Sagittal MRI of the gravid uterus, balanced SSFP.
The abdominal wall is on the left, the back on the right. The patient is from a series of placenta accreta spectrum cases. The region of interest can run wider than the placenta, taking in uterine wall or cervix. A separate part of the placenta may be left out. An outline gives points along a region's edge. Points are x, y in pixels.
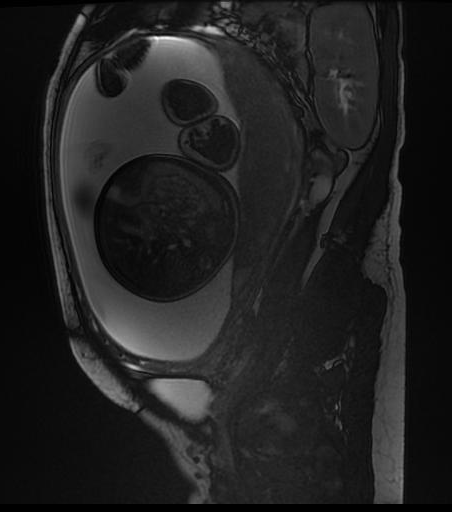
The placenta accreta region of interest spans about 70% of the picture's height.
Position of the placenta accreta region of interest: outline 215,37 250,49 273,72 301,126 307,160 295,212 248,313 239,322 241,355 227,384 188,373 214,346 230,314 234,251 242,226 240,169 246,137 224,62 208,40.